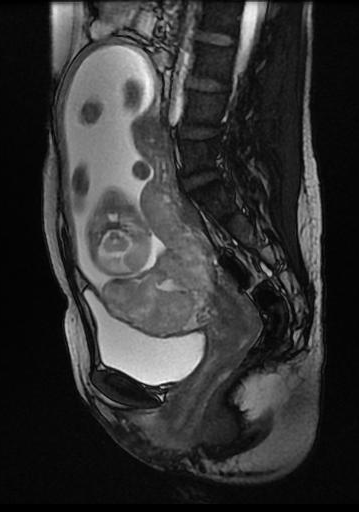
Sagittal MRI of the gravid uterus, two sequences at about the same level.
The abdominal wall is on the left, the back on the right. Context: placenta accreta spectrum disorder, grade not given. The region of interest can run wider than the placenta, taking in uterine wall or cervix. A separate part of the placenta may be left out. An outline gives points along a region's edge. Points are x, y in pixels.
Image 1, balanced turbo field echo: placenta accreta region of interest, outline 152,181 168,186 198,214 245,305 255,308 262,323 250,341 230,349 201,328 151,335 104,310 98,298 104,284 141,275 165,249 139,206 142,188.
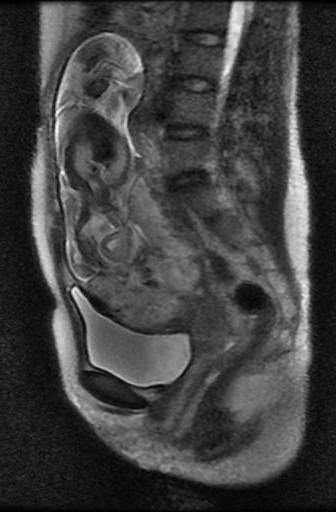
Image 2, single-shot turbo spin echo (ssh-TSE): region of interest, outline 147,169 205,243 214,274 245,321 237,342 201,351 183,330 148,332 126,324 84,291 88,280 106,270 130,266 142,247 142,233 130,221 128,191.